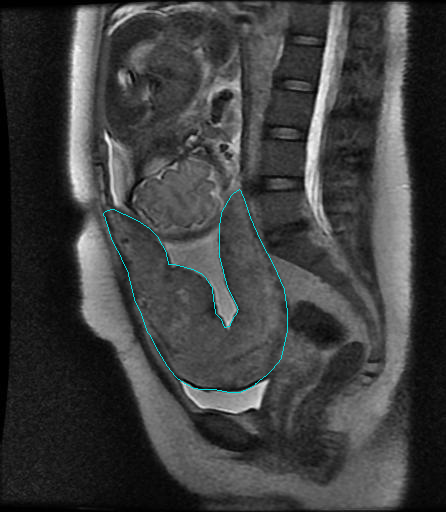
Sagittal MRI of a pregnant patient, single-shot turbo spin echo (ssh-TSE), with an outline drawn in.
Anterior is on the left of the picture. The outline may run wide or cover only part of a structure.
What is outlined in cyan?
The region of interest for placenta accreta. It takes up about 8% of the picture's area.